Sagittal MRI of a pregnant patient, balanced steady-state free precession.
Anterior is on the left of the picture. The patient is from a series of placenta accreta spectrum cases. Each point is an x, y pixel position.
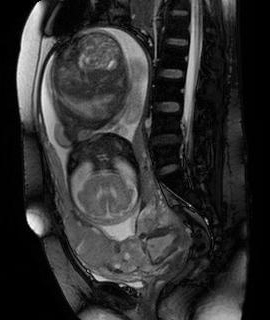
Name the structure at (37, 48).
Subcutaneous fat.
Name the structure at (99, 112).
Fetal trunk.
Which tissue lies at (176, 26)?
Maternal vertebral body.
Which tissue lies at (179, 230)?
Placenta.